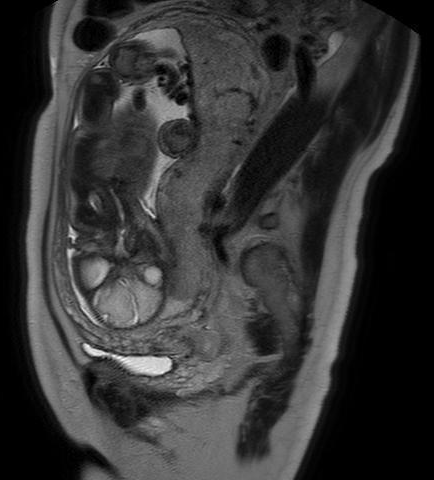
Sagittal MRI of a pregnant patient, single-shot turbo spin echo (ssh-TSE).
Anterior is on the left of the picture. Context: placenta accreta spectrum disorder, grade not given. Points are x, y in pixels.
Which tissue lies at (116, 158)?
Fetal trunk.
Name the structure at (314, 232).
Gluteal muscle.
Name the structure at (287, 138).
Iliopsoas muscle.
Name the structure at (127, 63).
Fetal limb.
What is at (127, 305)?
Fetal brain.